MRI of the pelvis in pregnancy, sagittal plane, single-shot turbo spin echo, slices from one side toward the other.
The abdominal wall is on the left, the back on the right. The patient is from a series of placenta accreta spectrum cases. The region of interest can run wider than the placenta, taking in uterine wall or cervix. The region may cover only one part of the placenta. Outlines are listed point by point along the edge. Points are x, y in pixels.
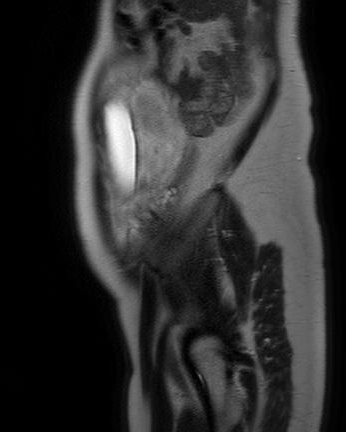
Image 1: placental region of interest, outline (145, 76) (159, 78) (180, 101) (178, 117) (185, 130) (185, 153) (170, 186) (139, 207) (139, 163) (129, 86).
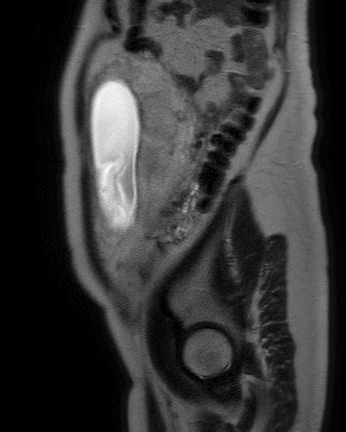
Image 2: region of interest, outline (138, 54) (158, 58) (174, 70) (203, 134) (168, 227) (147, 240) (135, 232) (142, 111) (134, 89) (104, 73) (122, 55).
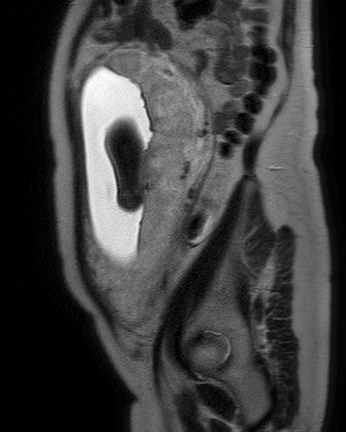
Image 3: region of interest, outline (141, 50) (177, 58) (195, 78) (211, 107) (215, 145) (210, 168) (165, 263) (152, 312) (139, 327) (128, 323) (106, 301) (95, 279) (87, 239) (119, 266) (132, 267) (138, 261) (146, 180) (156, 129) (152, 127) (145, 87) (112, 68) (103, 56) (107, 59) (118, 53).
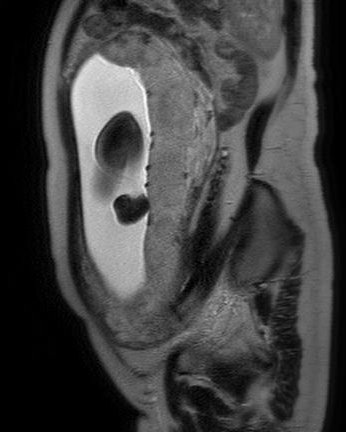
Image 4: region of interest, outline (133, 26) (148, 26) (170, 42) (200, 77) (214, 123) (213, 163) (186, 222) (183, 287) (174, 301) (156, 309) (129, 305) (147, 285) (150, 93) (136, 67) (106, 58) (99, 44).
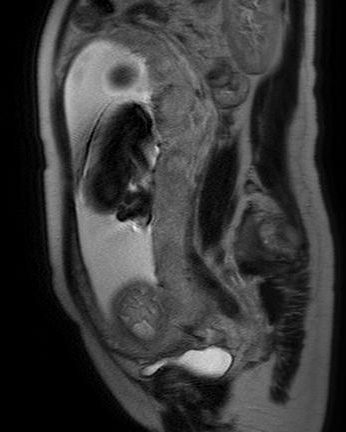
Image 5: region of interest, outline (122, 24) (146, 24) (167, 33) (196, 64) (214, 102) (214, 133) (190, 229) (190, 261) (216, 310) (189, 344) (168, 353) (155, 351) (166, 326) (154, 243) (154, 184) (164, 136) (151, 99) (152, 64) (135, 45) (107, 33).
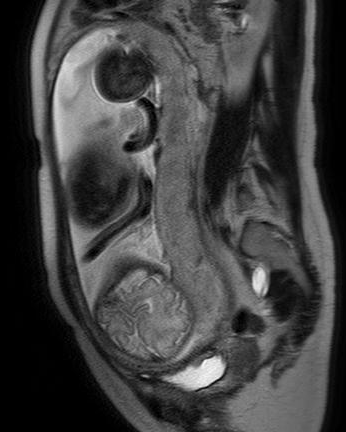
Image 6: region of interest, outline (139, 17) (162, 21) (177, 37) (198, 75) (208, 108) (208, 127) (197, 156) (193, 202) (200, 233) (226, 285) (229, 309) (228, 324) (219, 339) (198, 351) (195, 351) (195, 309) (165, 249) (155, 210) (157, 172) (163, 149) (157, 136) (162, 120) (160, 72) (144, 48) (120, 33) (123, 20).
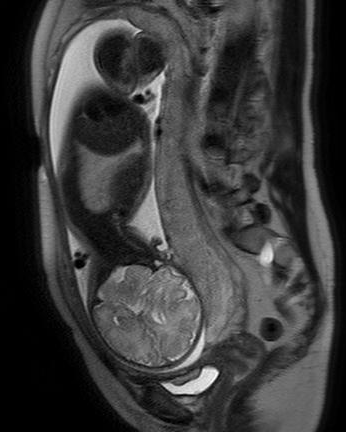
Image 7: region of interest, outline (130, 5) (168, 17) (180, 29) (187, 50) (190, 84) (184, 156) (211, 232) (244, 283) (244, 331) (252, 336) (260, 350) (261, 359) (253, 371) (239, 378) (228, 365) (205, 360) (206, 304) (184, 259) (169, 241) (164, 225) (156, 165) (172, 54) (166, 36) (125, 19) (121, 12).
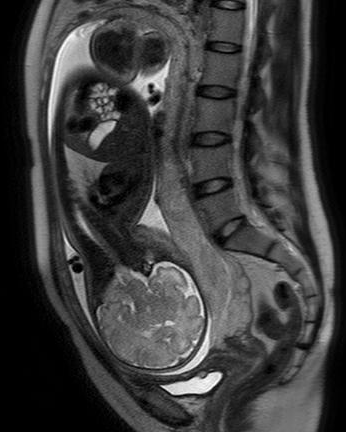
Image 8: region of interest, outline (120, 5) (158, 10) (177, 23) (186, 40) (187, 74) (177, 147) (188, 196) (207, 237) (235, 259) (243, 274) (252, 309) (250, 332) (264, 347) (252, 368) (235, 375) (216, 362) (206, 365) (212, 306) (193, 261) (175, 242) (155, 197) (161, 183) (165, 116) (162, 100) (169, 78) (171, 37) (130, 16) (99, 19) (99, 14).
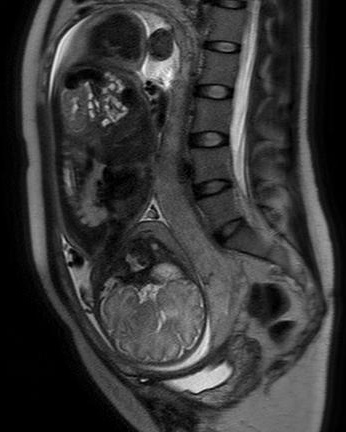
Image 9: region of interest, outline (181, 25) (192, 60) (179, 163) (198, 217) (215, 247) (242, 271) (247, 289) (236, 329) (225, 347) (214, 353) (212, 321) (201, 279) (166, 220) (154, 190) (158, 153) (170, 121) (182, 62) (178, 33).
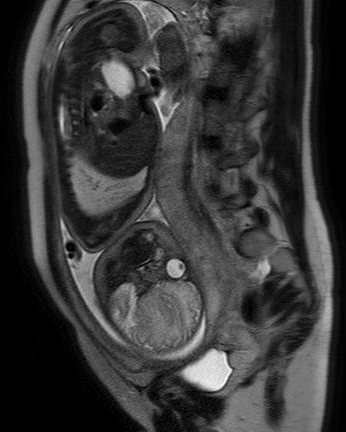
Image 10: region of interest, outline (191, 93) (197, 97) (190, 154) (192, 182) (224, 247) (233, 281) (232, 313) (221, 324) (214, 342) (205, 340) (207, 307) (202, 284) (167, 218) (156, 178) (167, 126).
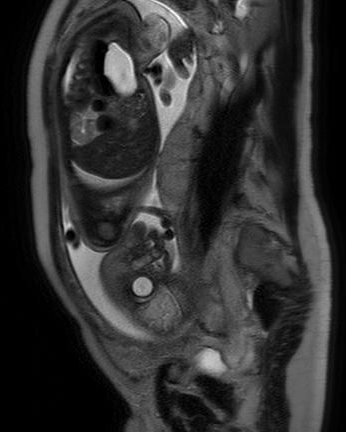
Image 11: region of interest, outline (215, 88) (215, 107) (195, 176) (191, 222) (186, 223) (167, 210) (161, 193) (163, 147) (181, 118) (196, 109).
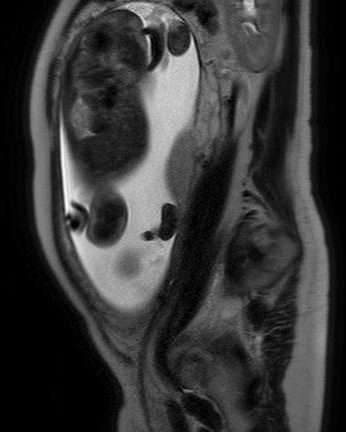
Image 12: region of interest, outline (215, 122) (210, 149) (199, 181) (182, 212) (170, 191) (168, 176) (179, 135).